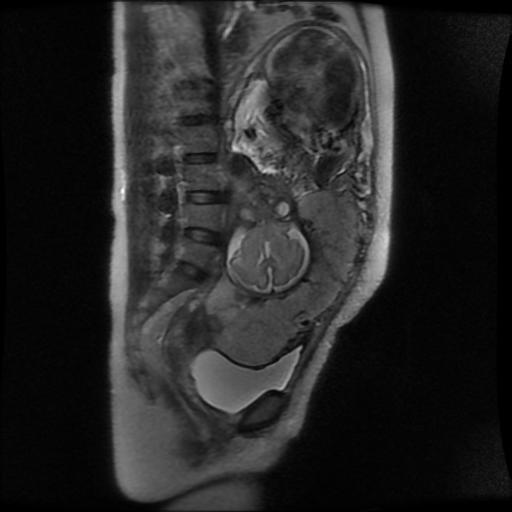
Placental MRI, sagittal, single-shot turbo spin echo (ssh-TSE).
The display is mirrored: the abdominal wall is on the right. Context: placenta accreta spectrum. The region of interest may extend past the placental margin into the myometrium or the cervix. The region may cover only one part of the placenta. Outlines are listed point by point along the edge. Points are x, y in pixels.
The placental region of interest fills about 6% of the picture.
Placental region of interest: outline (366, 156) (316, 191) (304, 192) (298, 202) (302, 224) (314, 246) (314, 269) (302, 287) (276, 302) (248, 302) (230, 286) (221, 269) (183, 302) (166, 346) (188, 366) (200, 352) (211, 348) (237, 364) (256, 369) (296, 348) (334, 304) (363, 247) (369, 200).